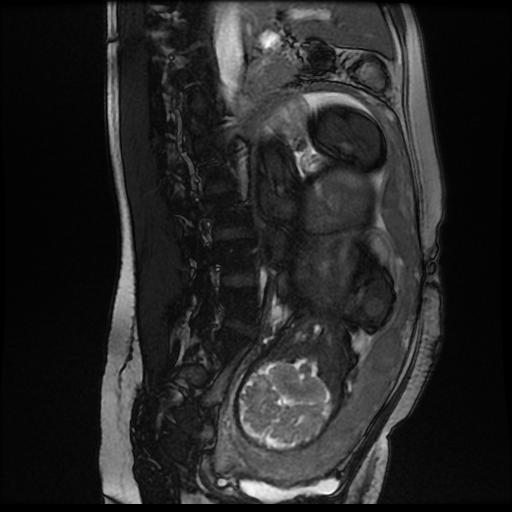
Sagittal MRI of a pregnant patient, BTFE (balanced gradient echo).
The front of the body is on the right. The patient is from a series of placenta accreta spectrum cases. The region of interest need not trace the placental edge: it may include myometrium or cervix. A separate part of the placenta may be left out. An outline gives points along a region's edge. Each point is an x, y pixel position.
Region of interest for placenta accreta: outline 387,119 393,160 384,194 384,217 401,257 404,289 397,310 370,348 348,404 326,435 300,455 256,453 221,426 250,474 283,490 312,486 357,444 391,390 411,341 421,285 420,245 407,162.
- At its thickest the region measures about 10% of its long extent.